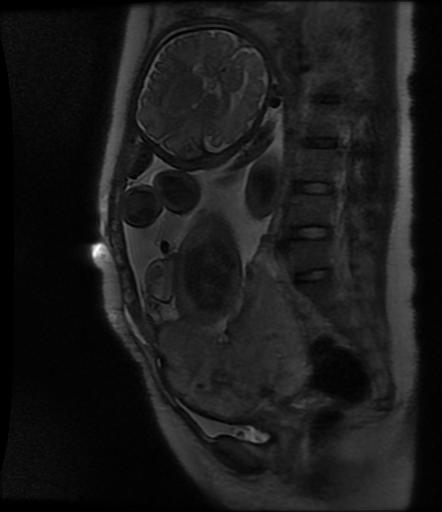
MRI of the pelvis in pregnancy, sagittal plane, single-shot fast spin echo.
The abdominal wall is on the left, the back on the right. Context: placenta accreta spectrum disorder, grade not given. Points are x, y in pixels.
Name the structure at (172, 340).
Placenta.
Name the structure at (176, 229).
Amniotic fluid.
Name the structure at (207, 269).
Fetal trunk.
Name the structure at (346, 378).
Rectum or sigmoid colon.
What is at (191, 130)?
Fetal brain.